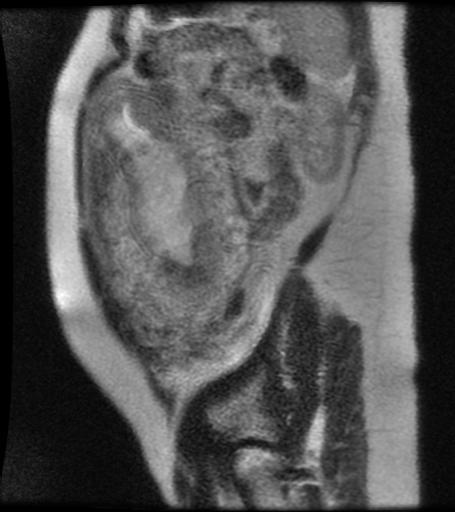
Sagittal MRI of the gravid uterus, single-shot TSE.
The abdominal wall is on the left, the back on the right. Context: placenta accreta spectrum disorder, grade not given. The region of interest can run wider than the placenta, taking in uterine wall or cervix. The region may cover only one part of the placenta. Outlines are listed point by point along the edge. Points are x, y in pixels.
Region of interest for placenta accreta: outline 167,92 195,109 215,139 244,227 245,259 229,293 219,341 213,350 190,362 155,356 126,325 95,253 92,186 100,141 123,177 131,236 140,256 168,280 184,286 205,277 189,207 188,170.
- The region fills about 8% of the picture.